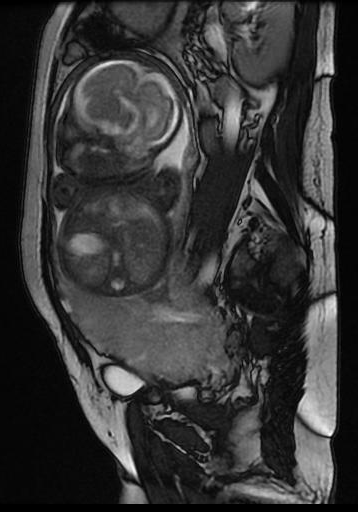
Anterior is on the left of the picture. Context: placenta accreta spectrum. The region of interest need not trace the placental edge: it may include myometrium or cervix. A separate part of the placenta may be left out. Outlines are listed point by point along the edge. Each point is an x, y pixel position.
Sagittal MRI of a pregnant patient, balanced turbo field echo.
The region of interest for placenta accreta takes up about 8% of the picture's area.
Region of interest for placenta accreta: outline 188,147 199,153 181,254 195,285 222,316 225,345 223,362 210,377 180,383 151,378 97,352 61,299 49,225 71,284 110,299 151,297 169,270.